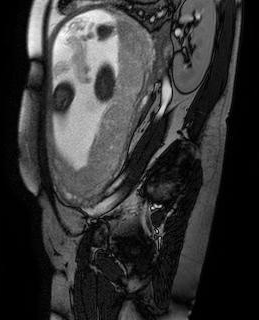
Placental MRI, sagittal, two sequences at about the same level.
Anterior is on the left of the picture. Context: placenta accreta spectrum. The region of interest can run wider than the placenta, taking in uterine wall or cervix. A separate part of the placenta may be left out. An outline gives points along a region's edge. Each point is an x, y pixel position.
Image 1, balanced steady-state free precession: region of interest for placenta accreta, outline (121, 11) (140, 23) (154, 42) (153, 102) (134, 130) (119, 171) (100, 201) (89, 206) (68, 205) (59, 198) (53, 184) (48, 141) (71, 170) (82, 172) (89, 166) (88, 157) (119, 86).
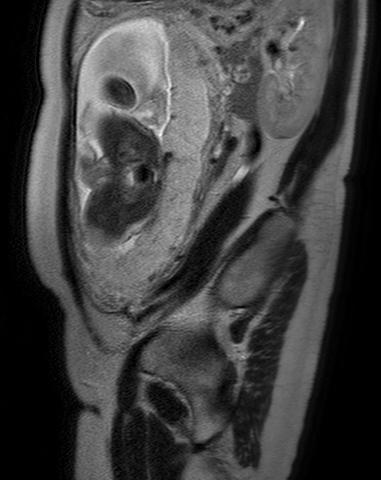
Image 2, single-shot TSE: region of interest, outline (172, 16) (201, 31) (219, 50) (223, 94) (214, 156) (198, 223) (175, 268) (137, 309) (113, 310) (93, 305) (78, 249) (128, 253) (160, 219) (169, 179) (162, 134) (171, 116) (167, 26).